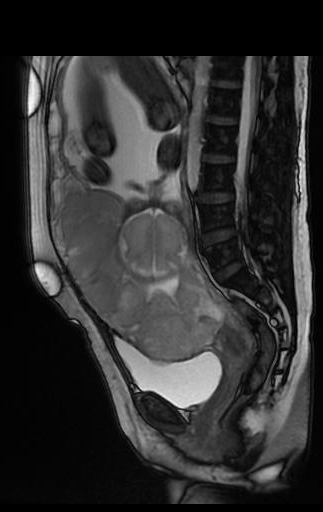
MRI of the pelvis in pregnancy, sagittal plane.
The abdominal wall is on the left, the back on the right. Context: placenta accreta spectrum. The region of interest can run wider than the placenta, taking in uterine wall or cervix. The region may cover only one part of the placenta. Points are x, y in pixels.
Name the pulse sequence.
Balanced steady-state free precession.
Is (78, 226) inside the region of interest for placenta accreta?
Yes, it lies within the region.
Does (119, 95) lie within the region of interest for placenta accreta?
No, it lies outside the region.
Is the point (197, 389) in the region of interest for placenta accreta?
No, it lies outside the region.